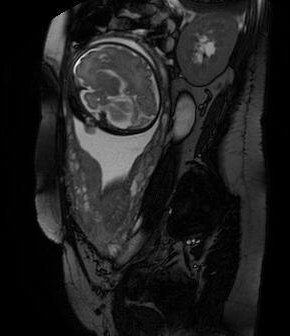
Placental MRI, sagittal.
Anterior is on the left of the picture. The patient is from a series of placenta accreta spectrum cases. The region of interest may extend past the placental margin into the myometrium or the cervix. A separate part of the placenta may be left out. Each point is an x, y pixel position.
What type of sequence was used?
Balanced turbo field echo.
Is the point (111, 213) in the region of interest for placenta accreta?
Yes, it lies within the region.
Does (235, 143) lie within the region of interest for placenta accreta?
No.
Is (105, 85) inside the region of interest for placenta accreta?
No, it is outside.